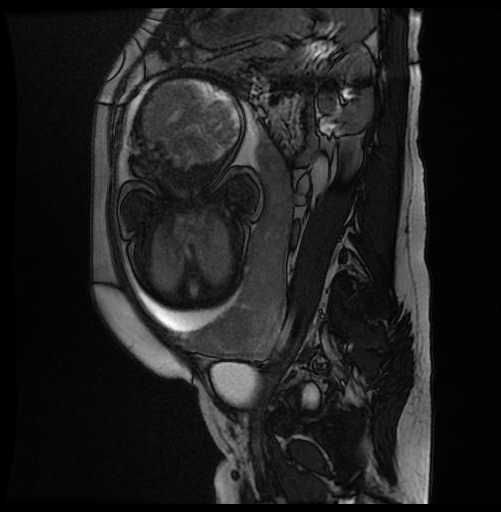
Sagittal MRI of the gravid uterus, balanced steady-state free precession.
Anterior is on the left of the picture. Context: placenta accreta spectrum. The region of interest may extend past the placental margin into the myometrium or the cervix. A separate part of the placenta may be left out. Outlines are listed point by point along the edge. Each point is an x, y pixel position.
- The region of interest for placenta accreta spans about 45% of the picture's height.
Position of the region of interest for placenta accreta: outline (266, 129) (294, 185) (283, 328) (267, 356) (225, 361) (190, 348) (174, 333) (206, 324) (236, 295) (265, 203) (257, 148).